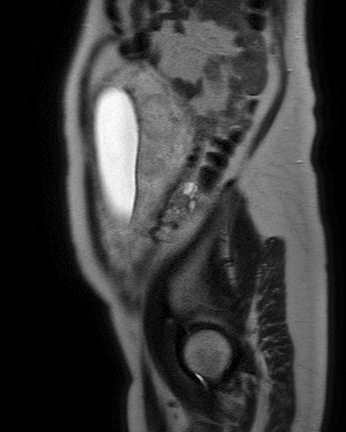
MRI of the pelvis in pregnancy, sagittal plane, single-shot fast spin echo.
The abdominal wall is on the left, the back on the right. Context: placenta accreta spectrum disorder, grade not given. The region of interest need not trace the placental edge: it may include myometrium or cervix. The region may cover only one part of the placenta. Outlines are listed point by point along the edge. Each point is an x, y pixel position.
Position of the placenta accreta region of interest: outline 137,61 170,79 194,120 194,151 148,233 130,223 137,203 138,111 133,95 113,75.
The region is at most about 30% as thick as it is long.